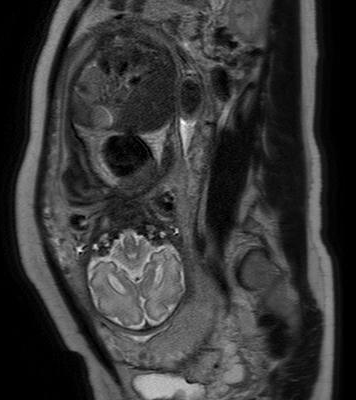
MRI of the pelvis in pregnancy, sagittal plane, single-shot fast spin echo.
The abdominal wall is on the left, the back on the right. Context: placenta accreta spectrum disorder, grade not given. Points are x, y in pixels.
Paraspinal muscle: (281, 59), (281, 116), (284, 181) and (292, 219).
Fetal trunk: (160, 66) and (144, 110).
Iliopsoas muscle: (221, 219).
Placenta: (192, 322).